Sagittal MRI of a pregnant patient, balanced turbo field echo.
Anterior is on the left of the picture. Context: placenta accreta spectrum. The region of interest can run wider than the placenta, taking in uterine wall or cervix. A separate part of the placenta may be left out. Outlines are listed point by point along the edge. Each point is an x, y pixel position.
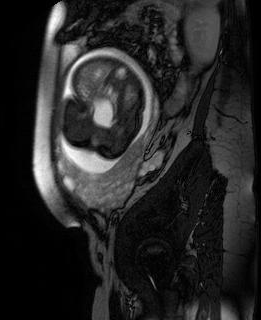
Position of the placental region of interest: outline 154,129 151,141 140,163 132,190 123,207 117,208 113,213 107,215 75,202 60,178 55,161 56,149 73,167 84,174 91,176 103,174 132,145.
The region takes up about 4% of the picture's area. It spans about 25% of the picture's height.